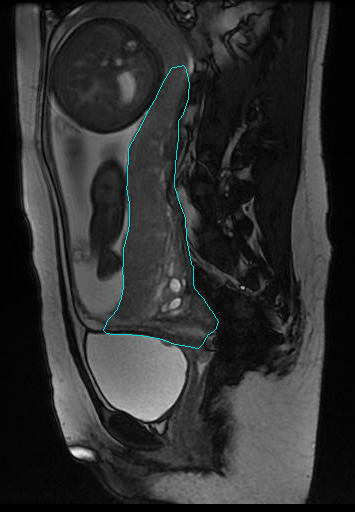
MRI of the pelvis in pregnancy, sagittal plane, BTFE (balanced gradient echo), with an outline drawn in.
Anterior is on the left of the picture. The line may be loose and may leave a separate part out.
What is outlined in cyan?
The region of interest for placenta accreta. It spans about 55% of the picture's height.